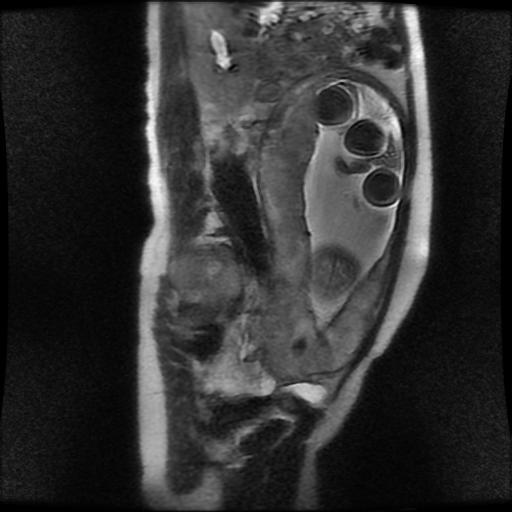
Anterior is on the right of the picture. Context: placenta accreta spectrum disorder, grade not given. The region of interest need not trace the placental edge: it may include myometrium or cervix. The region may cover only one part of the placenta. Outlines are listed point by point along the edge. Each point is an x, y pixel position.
MRI of the pelvis in pregnancy, sagittal plane, single-shot fast spin echo.
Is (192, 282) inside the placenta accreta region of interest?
No, it is outside.
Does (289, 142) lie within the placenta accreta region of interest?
Yes.
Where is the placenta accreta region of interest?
Placenta accreta region of interest: outline (303, 82) (280, 100) (268, 120) (259, 159) (271, 278) (248, 340) (253, 355) (275, 381) (336, 370) (361, 347) (382, 300) (390, 261) (391, 237) (338, 319) (319, 333) (304, 280) (307, 244) (302, 232) (302, 172) (314, 152) (316, 120).